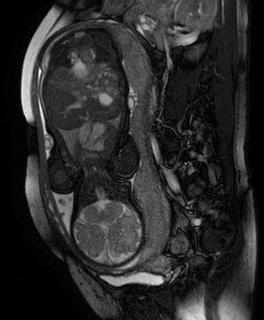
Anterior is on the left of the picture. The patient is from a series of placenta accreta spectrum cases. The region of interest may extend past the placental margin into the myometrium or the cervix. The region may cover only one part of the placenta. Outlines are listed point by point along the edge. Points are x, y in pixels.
Sagittal MRI of a pregnant patient, BTFE (balanced gradient echo).
{"region of interest for placenta accreta": "outline 96,20 116,20 128,27 147,49 152,65 152,83 147,98 149,145 172,218 162,252 170,257 171,265 169,271 164,273 134,268 142,256 148,235 146,218 135,199 140,151 130,132 139,96 129,81 120,39 110,29 98,26"}
From top to bottom the region covers roughly 80% of the picture. It takes up about 7% of the picture's area.